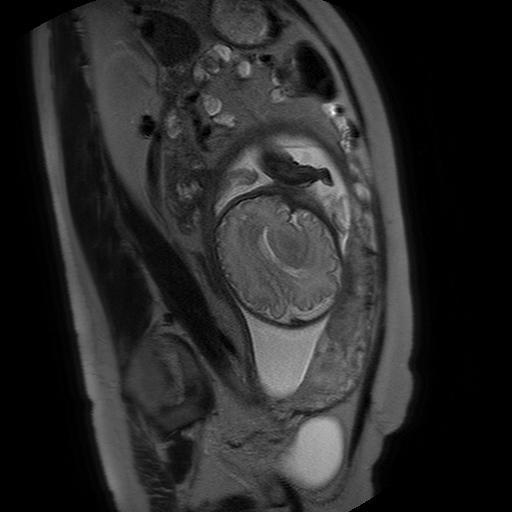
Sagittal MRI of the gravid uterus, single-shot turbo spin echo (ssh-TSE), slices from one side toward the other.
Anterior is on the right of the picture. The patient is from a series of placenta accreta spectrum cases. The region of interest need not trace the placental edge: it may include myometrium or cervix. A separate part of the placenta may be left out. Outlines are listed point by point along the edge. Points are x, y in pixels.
Image 1: placental region of interest, outline (357, 204) (348, 239) (342, 304) (313, 357) (304, 386) (280, 404) (299, 411) (331, 407) (359, 382) (381, 273) (370, 212).
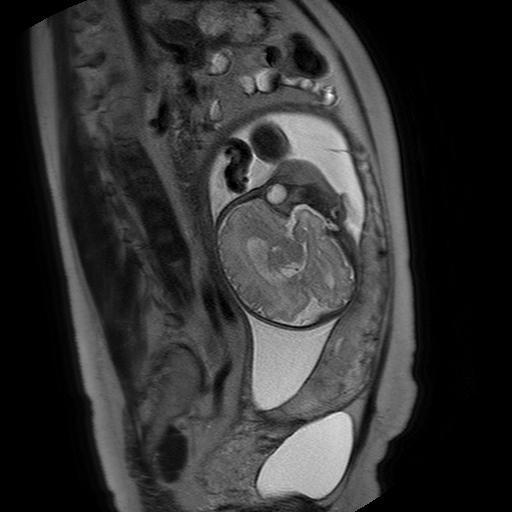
Image 2: region of interest, outline (374, 210) (362, 234) (360, 293) (333, 327) (310, 378) (279, 409) (255, 415) (281, 421) (324, 415) (350, 404) (368, 381) (389, 291) (385, 223).
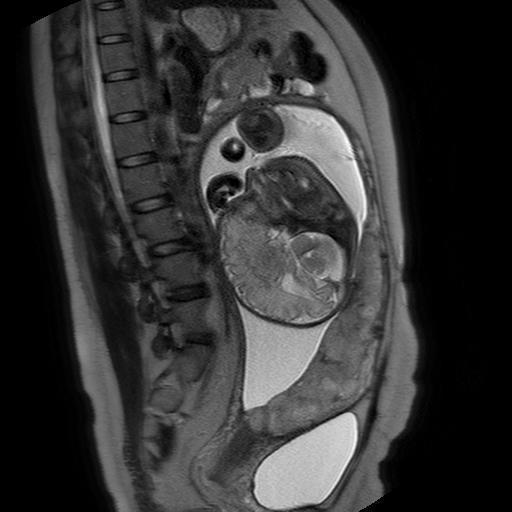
Image 3: region of interest, outline (373, 218) (366, 219) (353, 289) (319, 356) (270, 405) (240, 412) (236, 402) (199, 451) (191, 468) (202, 495) (217, 505) (274, 449) (365, 394) (377, 368) (388, 276) (383, 228).
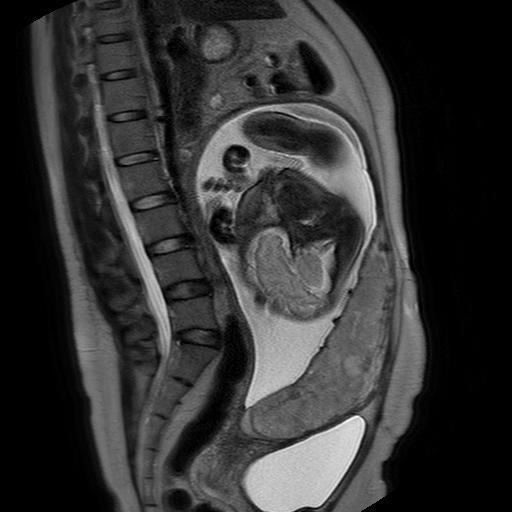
Image 4: region of interest, outline (381, 222) (368, 248) (355, 295) (310, 370) (282, 392) (250, 408) (236, 408) (192, 467) (194, 489) (221, 500) (256, 458) (349, 415) (372, 399) (385, 369) (394, 306) (388, 243).
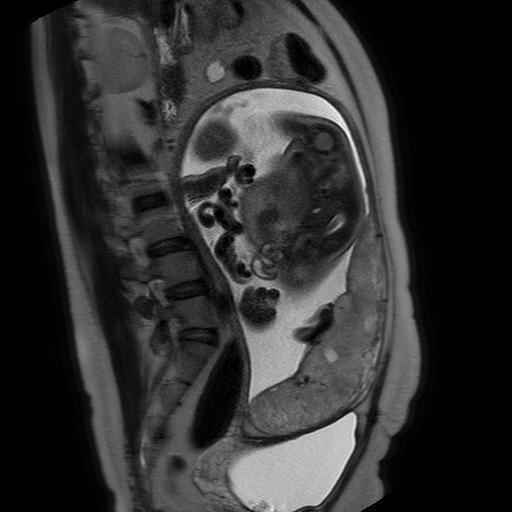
Image 5: region of interest, outline (373, 214) (354, 253) (349, 288) (335, 303) (324, 336) (295, 376) (250, 404) (242, 426) (252, 437) (293, 436) (333, 421) (370, 390) (386, 305) (384, 245).
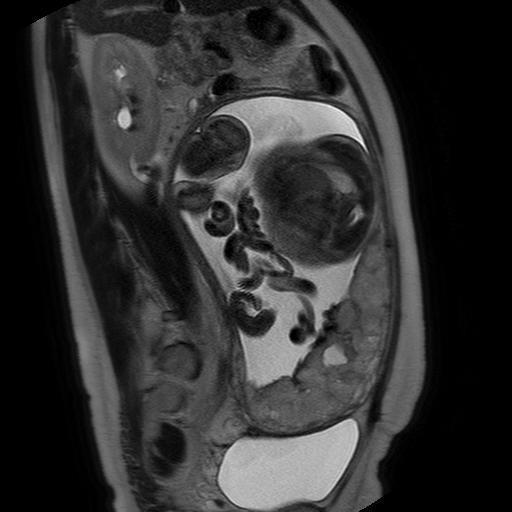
Image 6: region of interest, outline (384, 216) (359, 260) (350, 295) (337, 304) (339, 317) (334, 329) (304, 362) (294, 383) (282, 380) (257, 390) (247, 384) (239, 388) (245, 416) (262, 430) (277, 436) (309, 432) (351, 413) (371, 389) (393, 306) (392, 256).
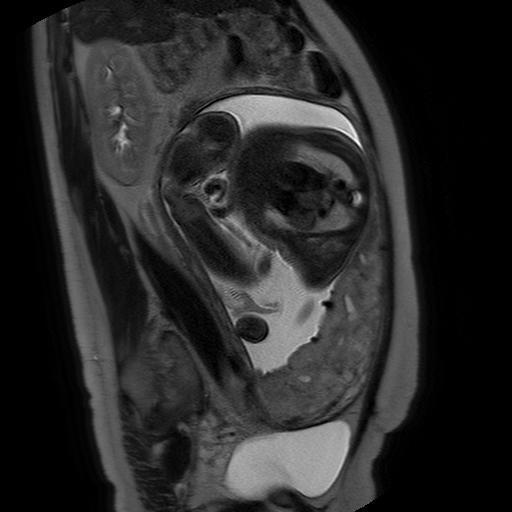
Image 7: region of interest, outline (374, 211) (332, 293) (319, 335) (294, 355) (289, 372) (253, 372) (258, 403) (277, 423) (310, 426) (334, 418) (360, 395) (385, 308) (381, 222).
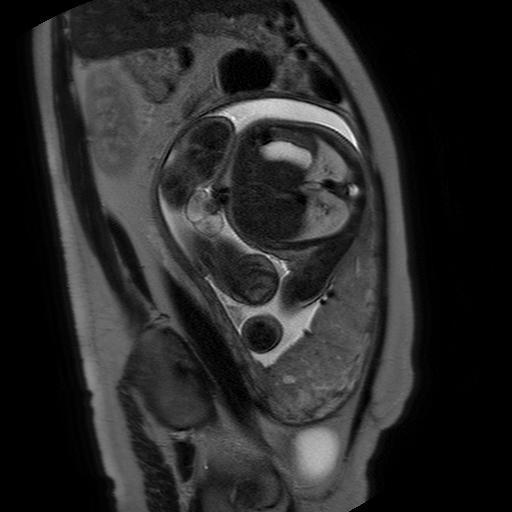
Image 8: region of interest, outline (371, 207) (314, 320) (315, 333) (267, 369) (256, 363) (252, 380) (263, 406) (286, 424) (326, 416) (363, 380) (376, 336) (381, 263).
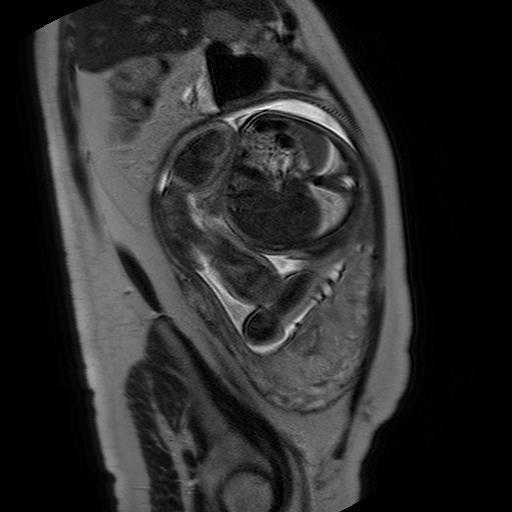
Image 9: region of interest, outline (370, 232) (339, 285) (278, 353) (259, 357) (230, 342) (247, 374) (279, 406) (326, 407) (353, 385) (369, 339) (376, 285).
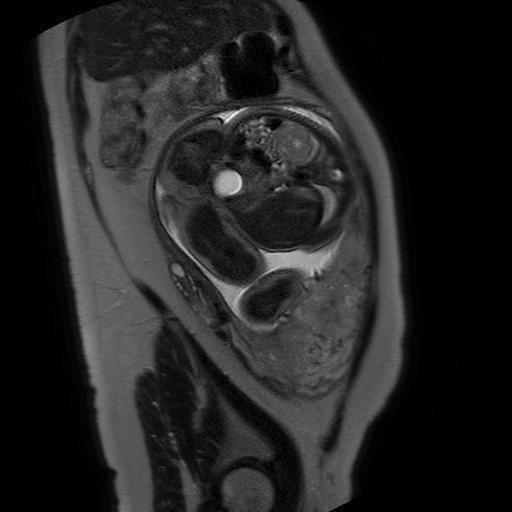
Image 10: region of interest, outline (365, 197) (322, 282) (278, 327) (249, 328) (231, 313) (231, 336) (254, 375) (277, 394) (317, 398) (357, 354) (372, 259) (372, 213).
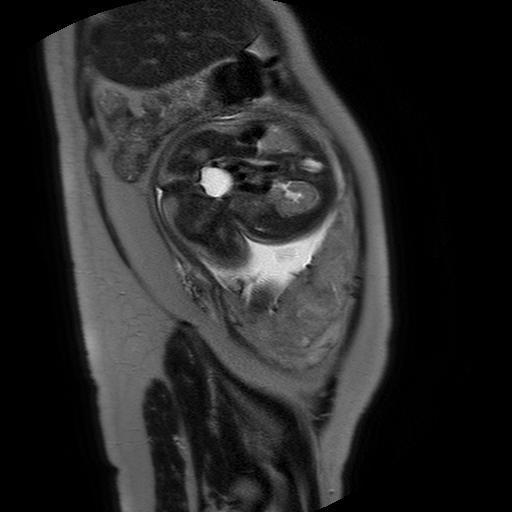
Image 11: region of interest, outline (344, 198) (323, 249) (268, 316) (250, 313) (235, 290) (221, 284) (238, 336) (270, 363) (299, 371) (322, 361) (339, 336) (356, 260) (352, 207).
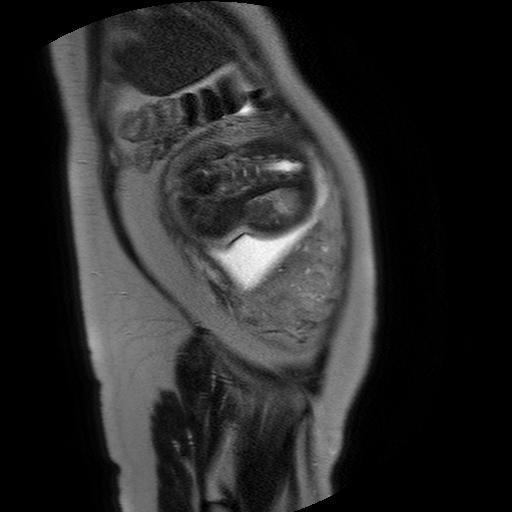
Image 12: region of interest, outline (333, 189) (315, 228) (266, 284) (247, 293) (224, 289) (255, 337) (287, 350) (308, 347) (338, 307) (346, 238).